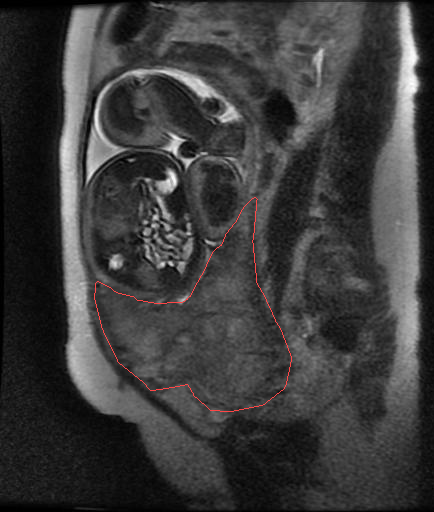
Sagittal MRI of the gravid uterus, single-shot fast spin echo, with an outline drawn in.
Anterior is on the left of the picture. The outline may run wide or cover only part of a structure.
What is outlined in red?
The region of interest for placenta accreta. It takes up about 9% of the picture's area.